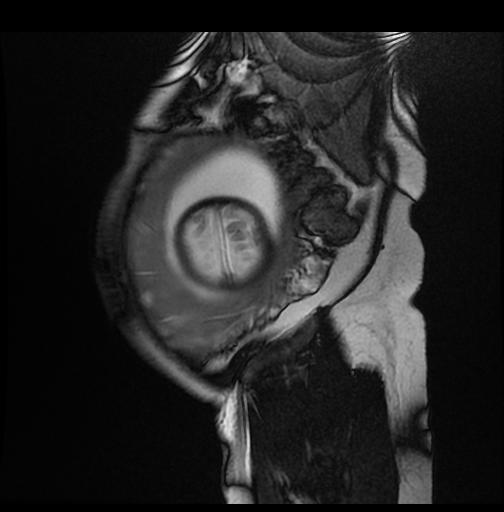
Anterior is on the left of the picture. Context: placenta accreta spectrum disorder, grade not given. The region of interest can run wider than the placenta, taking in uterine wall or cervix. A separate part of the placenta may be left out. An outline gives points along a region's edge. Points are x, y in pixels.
Sagittal MRI of a pregnant patient, BTFE (balanced gradient echo).
The placenta accreta region of interest takes up about 5% of the picture's area.
{"placenta accreta region of interest": "outline 206,134 223,148 196,165 166,205 176,274 204,301 273,284 261,310 223,343 177,352 143,312 125,236 142,183 177,144"}